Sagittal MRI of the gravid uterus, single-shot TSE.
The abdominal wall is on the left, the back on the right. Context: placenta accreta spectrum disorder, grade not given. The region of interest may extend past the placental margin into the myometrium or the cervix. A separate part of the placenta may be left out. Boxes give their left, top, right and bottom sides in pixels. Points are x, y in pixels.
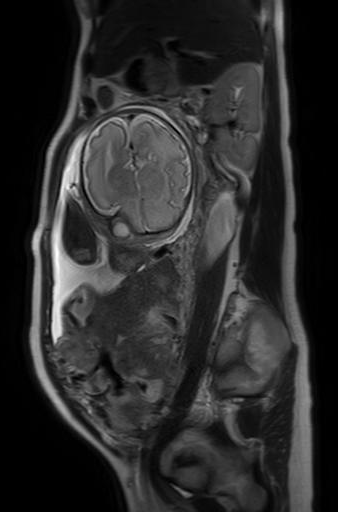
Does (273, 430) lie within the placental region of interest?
No.
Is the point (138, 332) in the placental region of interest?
Yes, it lies within the region.
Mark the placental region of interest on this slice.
Placental region of interest: box left=47, top=230, right=195, bottom=444.